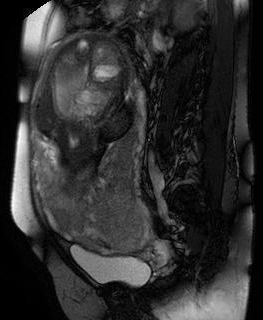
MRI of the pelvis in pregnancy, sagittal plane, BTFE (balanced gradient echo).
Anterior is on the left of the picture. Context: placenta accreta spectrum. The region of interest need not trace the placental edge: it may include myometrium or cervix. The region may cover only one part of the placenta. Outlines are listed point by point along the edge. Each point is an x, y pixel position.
Placenta accreta region of interest: outline 141,125 141,201 152,220 153,252 145,260 131,254 101,254 64,239 48,225 38,196 32,133 55,170 60,189 80,203 92,204 102,201 106,193 107,155.
Measurements: The region fills about 10% of the picture. From top to bottom the region covers roughly 40% of the picture.